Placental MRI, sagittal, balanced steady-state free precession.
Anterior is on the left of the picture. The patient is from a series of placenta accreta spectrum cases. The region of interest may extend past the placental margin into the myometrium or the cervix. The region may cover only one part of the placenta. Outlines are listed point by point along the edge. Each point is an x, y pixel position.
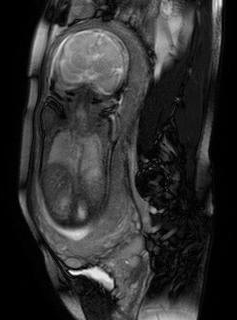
- At its thickest the region of interest for placenta accreta measures about 15% of its long extent.
Region of interest for placenta accreta: outline (94, 18) (101, 22) (118, 20) (132, 27) (150, 57) (150, 86) (143, 105) (131, 124) (125, 151) (130, 188) (140, 220) (140, 231) (137, 236) (116, 247) (100, 262) (85, 267) (69, 268) (59, 259) (69, 249) (93, 232) (104, 220) (112, 190) (116, 145) (121, 132) (121, 110) (133, 74) (133, 54) (125, 39) (117, 32) (108, 29) (67, 31) (74, 21).